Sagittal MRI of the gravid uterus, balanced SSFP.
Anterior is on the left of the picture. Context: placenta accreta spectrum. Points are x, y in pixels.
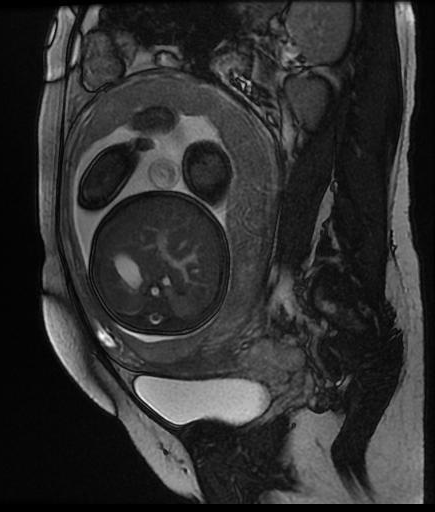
Fetal trunk: (127, 224) and (107, 299).
Myometrium: (198, 363).
Maternal bladder: (235, 403) and (178, 404).
Subcutaneous fat: (397, 421).
Pubic bone: (227, 469).